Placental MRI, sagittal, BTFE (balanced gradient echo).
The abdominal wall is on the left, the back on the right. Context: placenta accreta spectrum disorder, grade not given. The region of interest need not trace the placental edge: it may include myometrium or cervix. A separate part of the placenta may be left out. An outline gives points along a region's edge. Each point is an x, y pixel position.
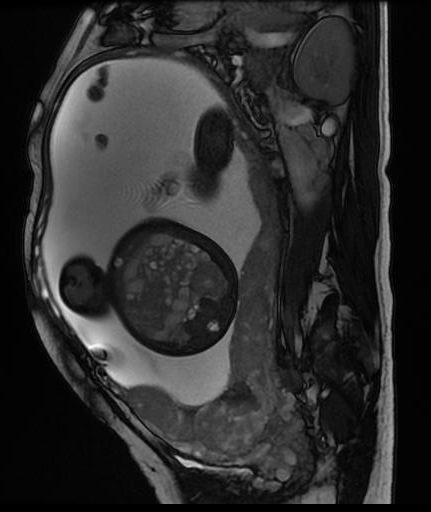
Region of interest for placenta accreta: outline (239, 128) (249, 132) (249, 140) (265, 159) (282, 231) (274, 325) (277, 366) (306, 429) (310, 463) (306, 471) (284, 477) (205, 466) (185, 457) (154, 434) (120, 394) (132, 387) (148, 386) (195, 409) (219, 401) (230, 390) (230, 344) (240, 315) (240, 273) (262, 222) (262, 207) (252, 187).
From top to bottom the region covers roughly 70% of the picture.